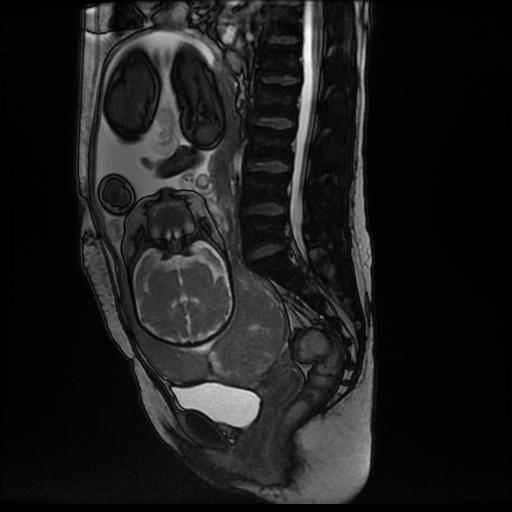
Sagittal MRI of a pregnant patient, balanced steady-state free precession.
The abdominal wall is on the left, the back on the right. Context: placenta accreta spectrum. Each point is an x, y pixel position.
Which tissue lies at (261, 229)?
Maternal vertebral body.
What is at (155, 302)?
Fetal brain.
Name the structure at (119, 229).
Amniotic fluid.
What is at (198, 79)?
Fetal limb.